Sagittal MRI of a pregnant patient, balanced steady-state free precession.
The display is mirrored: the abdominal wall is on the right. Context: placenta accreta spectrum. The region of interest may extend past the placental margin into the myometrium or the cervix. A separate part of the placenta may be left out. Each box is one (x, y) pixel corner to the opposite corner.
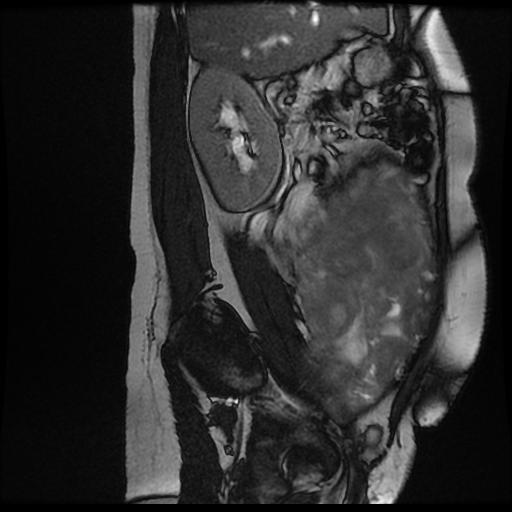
Placental region of interest: box (290, 163) to (434, 413).
- The region fills about 10% of the picture.
- At its thickest the region measures about 55% of its long extent.